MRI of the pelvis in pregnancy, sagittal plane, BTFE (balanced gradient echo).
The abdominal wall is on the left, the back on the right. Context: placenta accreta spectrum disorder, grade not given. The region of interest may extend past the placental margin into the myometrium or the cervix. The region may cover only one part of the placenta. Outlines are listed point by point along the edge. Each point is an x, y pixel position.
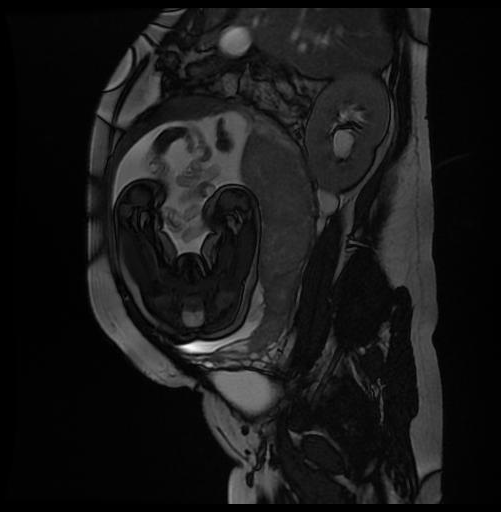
Region of interest for placenta accreta: outline 258,112 276,122 303,149 316,208 315,238 293,324 271,358 260,369 220,370 207,356 243,343 265,307 259,271 264,212 241,169.
The region is at most about 25% as thick as it is long.